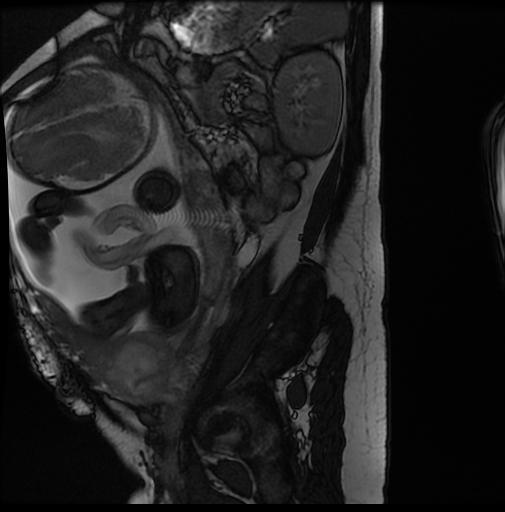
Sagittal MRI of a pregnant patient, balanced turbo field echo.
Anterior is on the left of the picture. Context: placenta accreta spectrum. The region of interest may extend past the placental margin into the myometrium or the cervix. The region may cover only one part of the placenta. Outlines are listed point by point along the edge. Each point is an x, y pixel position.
- The region of interest for placenta accreta takes up about 6% of the picture's area.
Position of the region of interest for placenta accreta: outline 184,131 223,191 230,221 229,289 220,327 188,399 150,402 122,398 98,384 51,343 32,310 31,292 60,306 90,332 116,337 182,330 195,319 206,306 206,249 190,203.